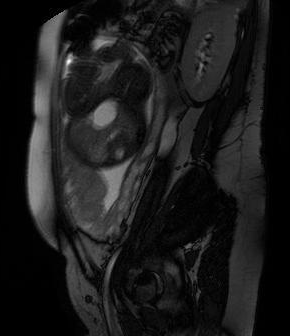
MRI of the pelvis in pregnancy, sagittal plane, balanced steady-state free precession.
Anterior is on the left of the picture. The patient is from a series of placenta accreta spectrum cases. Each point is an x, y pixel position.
{"maternal bowel": "(80, 33)", "fetal trunk": "(131, 79) and (104, 115)", "placenta": "(90, 178) and (89, 226)", "subcutaneous fat": "(242, 189) and (43, 193)", "gluteal muscle": "(194, 314)"}